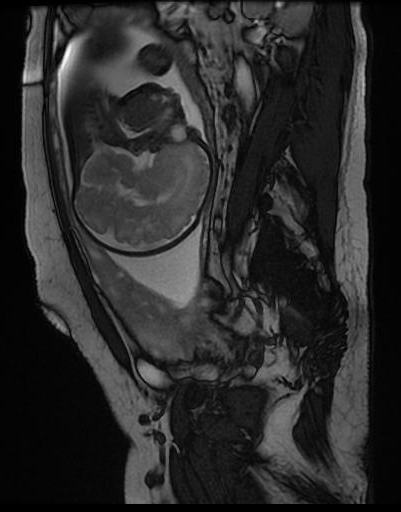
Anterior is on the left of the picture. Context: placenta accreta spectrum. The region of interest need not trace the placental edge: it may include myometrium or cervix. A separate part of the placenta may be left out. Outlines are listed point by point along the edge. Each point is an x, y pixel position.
Sagittal MRI of the gravid uterus, balanced steady-state free precession.
The placental region of interest is at most about 30% as thick as it is long. It fills about 3% of the picture.
{"placental region of interest": "outline 72,227 126,273 177,309 184,309 197,292 200,298 200,337 194,355 175,360 159,359 150,356 133,340 96,283"}